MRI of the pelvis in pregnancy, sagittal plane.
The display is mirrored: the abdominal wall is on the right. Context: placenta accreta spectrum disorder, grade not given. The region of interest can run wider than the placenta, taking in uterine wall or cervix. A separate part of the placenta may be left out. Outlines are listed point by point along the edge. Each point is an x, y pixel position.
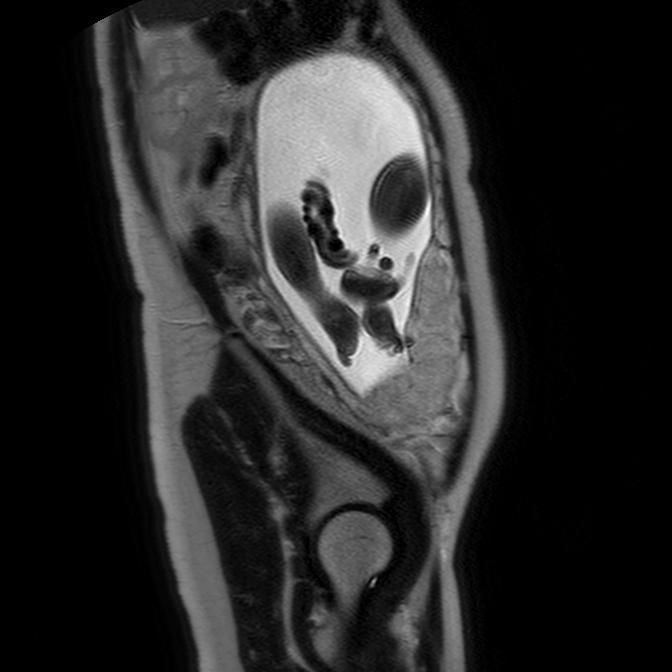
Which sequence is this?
Single-shot TSE.
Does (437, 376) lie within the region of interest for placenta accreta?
Yes, it is inside.
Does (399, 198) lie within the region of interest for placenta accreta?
No, it is outside.
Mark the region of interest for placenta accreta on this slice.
Region of interest for placenta accreta: outline 437,240 427,253 408,366 343,395 375,428 401,437 455,425 469,386 464,299.